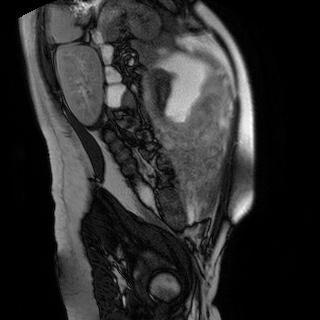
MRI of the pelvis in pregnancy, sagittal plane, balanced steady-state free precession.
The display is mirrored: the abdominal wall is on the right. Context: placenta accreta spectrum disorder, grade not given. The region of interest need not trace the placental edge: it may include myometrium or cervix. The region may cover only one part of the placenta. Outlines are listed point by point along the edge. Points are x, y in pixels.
Placental region of interest: outline (224, 71) (209, 77) (188, 119) (180, 123) (160, 117) (148, 81) (145, 83) (148, 109) (157, 139) (175, 171) (174, 183) (187, 224) (206, 218) (220, 187) (234, 114) (234, 96).
Measurements: The region spans about 50% of the picture's height.